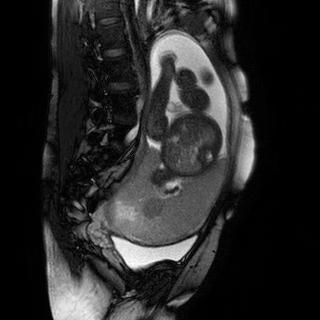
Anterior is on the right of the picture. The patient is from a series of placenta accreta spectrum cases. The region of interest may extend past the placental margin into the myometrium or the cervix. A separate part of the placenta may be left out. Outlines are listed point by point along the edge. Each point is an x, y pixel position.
MRI of the pelvis in pregnancy, sagittal plane, balanced steady-state free precession.
The placenta accreta region of interest takes up about 7% of the picture's area. From top to bottom the region covers roughly 30% of the picture.
{"placenta accreta region of interest": "outline 143,145 138,146 134,162 106,202 103,225 140,245 162,245 187,237 206,219 222,190 229,167 226,155 209,173 184,180 176,195 162,197 149,183 160,155"}